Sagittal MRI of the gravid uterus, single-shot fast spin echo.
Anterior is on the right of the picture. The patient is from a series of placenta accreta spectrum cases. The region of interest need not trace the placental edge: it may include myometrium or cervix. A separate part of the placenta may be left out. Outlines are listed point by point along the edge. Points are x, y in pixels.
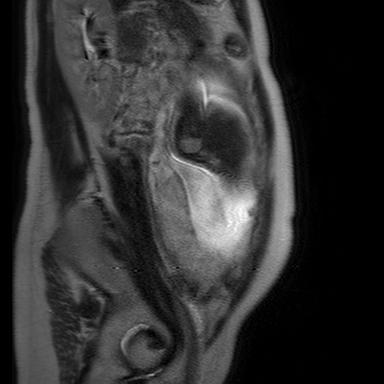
Measurements: The placenta accreta region of interest takes up about 3% of the picture's area. It spans about 40% of the picture's height.
Position of the placenta accreta region of interest: outline (156, 141) (150, 151) (148, 174) (164, 240) (180, 273) (202, 299) (224, 281) (228, 263) (225, 258) (204, 249) (195, 237) (183, 186).